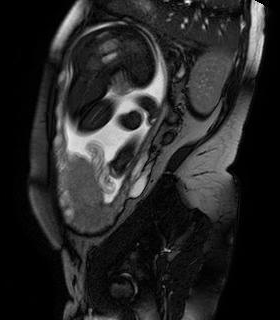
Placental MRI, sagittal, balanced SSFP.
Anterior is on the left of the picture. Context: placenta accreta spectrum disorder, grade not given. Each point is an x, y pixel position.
Position of the amniotic fluid: (156, 89) and (109, 139).
Position of the iliopsoas muscle: (156, 169).
Position of the placenta: (96, 217).
Position of the hip or thigh muscle: (100, 296).